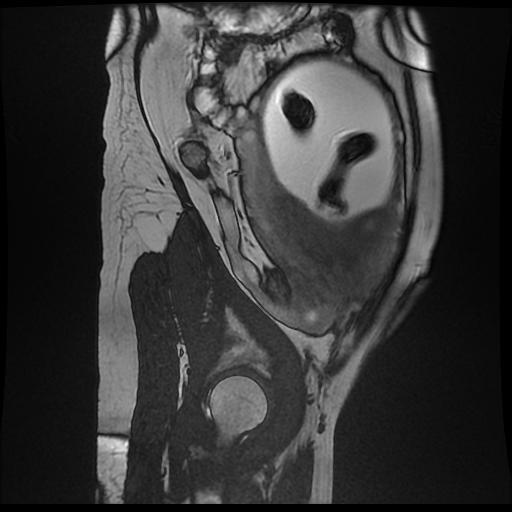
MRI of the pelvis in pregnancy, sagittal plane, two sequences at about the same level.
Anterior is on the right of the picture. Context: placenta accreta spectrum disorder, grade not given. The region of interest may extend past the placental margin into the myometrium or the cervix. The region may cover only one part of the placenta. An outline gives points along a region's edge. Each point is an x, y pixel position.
Image 1, balanced SSFP: placenta accreta region of interest, outline (256, 181) (241, 185) (242, 203) (289, 284) (293, 312) (322, 330) (363, 306) (389, 269) (404, 205) (396, 201) (334, 220) (285, 188).
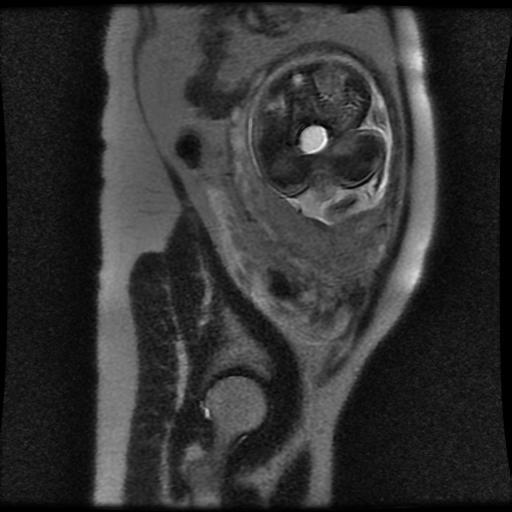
Image 2, single-shot turbo spin echo: region of interest, outline (235, 162) (240, 200) (297, 288) (330, 307) (362, 287) (393, 228) (395, 203) (332, 228) (291, 211).